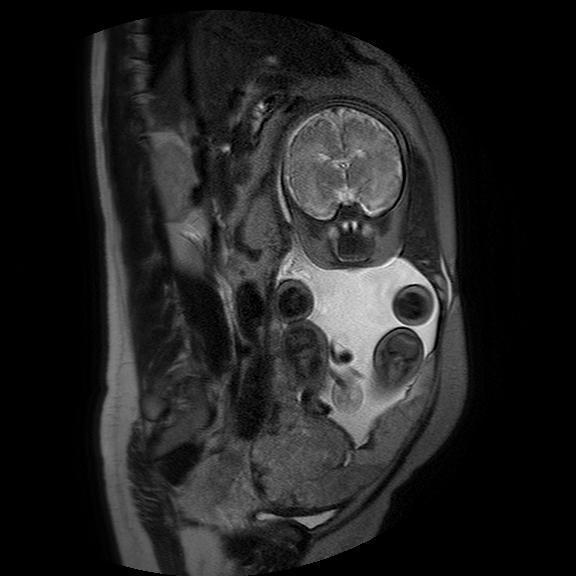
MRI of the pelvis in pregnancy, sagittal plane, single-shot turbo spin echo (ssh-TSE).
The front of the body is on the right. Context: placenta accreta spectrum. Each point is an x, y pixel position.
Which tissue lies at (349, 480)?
Placenta.
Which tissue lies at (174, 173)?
Maternal kidney.
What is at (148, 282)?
Paraspinal muscle.
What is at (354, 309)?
Amniotic fluid.
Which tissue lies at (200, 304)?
Iliopsoas muscle.